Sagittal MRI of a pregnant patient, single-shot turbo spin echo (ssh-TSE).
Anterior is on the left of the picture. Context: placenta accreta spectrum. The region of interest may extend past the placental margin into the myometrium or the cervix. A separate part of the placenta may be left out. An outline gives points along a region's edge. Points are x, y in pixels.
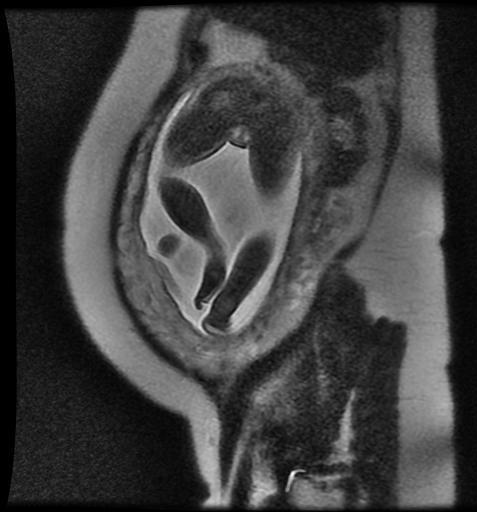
The placental region of interest takes up about 5% of the picture's area. It spans about 40% of the picture's height.
Position of the placental region of interest: outline 147,149 139,196 138,240 162,277 175,306 206,339 240,333 266,297 301,199 304,155 310,163 311,252 303,299 265,344 234,358 193,357 137,313 122,256 121,185 134,153.